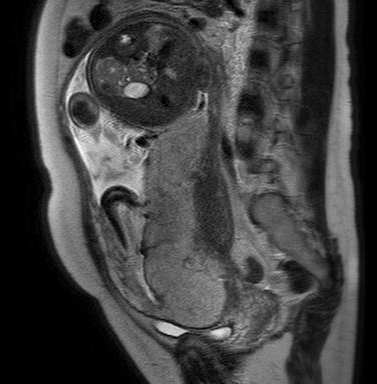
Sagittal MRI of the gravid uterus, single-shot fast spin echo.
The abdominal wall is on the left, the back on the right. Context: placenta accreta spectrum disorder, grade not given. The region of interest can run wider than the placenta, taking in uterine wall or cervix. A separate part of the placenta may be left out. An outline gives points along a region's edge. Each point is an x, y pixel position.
Measurements: From top to bottom the placenta accreta region of interest covers roughly 60% of the picture.
Placenta accreta region of interest: outline (204, 112) (219, 114) (218, 155) (232, 220) (233, 272) (239, 282) (274, 298) (274, 319) (253, 334) (227, 324) (186, 326) (150, 310) (159, 300) (143, 272) (149, 158) (160, 134).